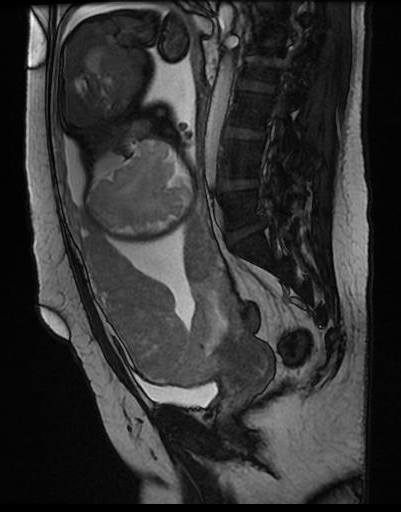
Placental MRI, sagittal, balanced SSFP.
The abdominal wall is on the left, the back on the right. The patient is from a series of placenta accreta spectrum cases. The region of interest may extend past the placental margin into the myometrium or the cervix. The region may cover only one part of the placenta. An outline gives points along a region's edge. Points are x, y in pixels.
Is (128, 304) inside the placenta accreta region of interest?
Yes, it lies within the region.
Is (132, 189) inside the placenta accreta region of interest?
No, it is outside.
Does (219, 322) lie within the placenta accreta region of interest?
Yes.
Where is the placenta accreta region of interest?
Placenta accreta region of interest: outline 203,183 218,248 240,300 244,330 252,339 269,345 273,360 270,375 234,389 224,389 212,378 191,387 145,380 96,300 83,258 82,240 87,231 105,239 140,273 170,293 173,312 184,328 191,330 197,300 185,273 184,246 199,209.